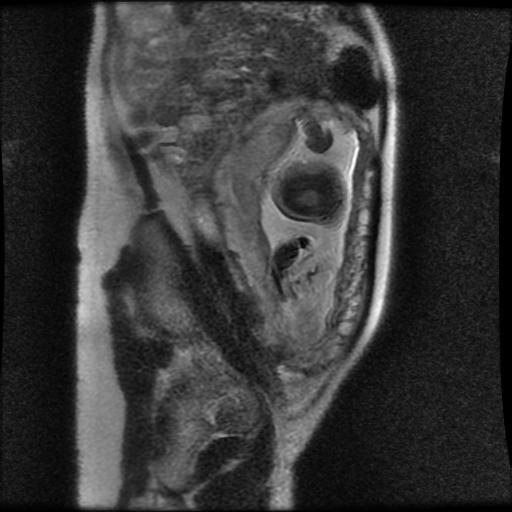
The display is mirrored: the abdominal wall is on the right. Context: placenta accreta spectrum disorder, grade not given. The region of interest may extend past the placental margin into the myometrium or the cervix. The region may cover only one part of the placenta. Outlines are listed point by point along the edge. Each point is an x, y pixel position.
Sagittal MRI of a pregnant patient, single-shot turbo spin echo.
Position of the placental region of interest: outline (310, 98) (256, 107) (230, 139) (210, 184) (228, 250) (271, 321) (277, 314) (266, 262) (268, 243) (259, 230) (259, 201) (265, 170) (280, 154) (296, 117) (301, 113) (319, 118) (333, 115) (331, 104).
From top to bottom the region covers roughly 45% of the picture. It fills about 4% of the picture.